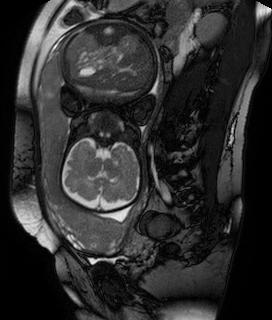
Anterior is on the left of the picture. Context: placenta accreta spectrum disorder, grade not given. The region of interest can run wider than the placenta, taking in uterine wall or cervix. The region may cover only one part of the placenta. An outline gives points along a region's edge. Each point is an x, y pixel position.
MRI of the pelvis in pregnancy, sagittal plane, balanced steady-state free precession.
The region of interest for placenta accreta is at most about 15% as thick as it is long. It spans about 65% of the picture's height.
Region of interest for placenta accreta: outline (57, 42) (56, 67) (60, 78) (56, 93) (65, 118) (56, 171) (61, 196) (91, 218) (117, 223) (122, 223) (138, 204) (129, 234) (119, 252) (94, 255) (71, 246) (54, 230) (44, 207) (37, 88) (50, 48).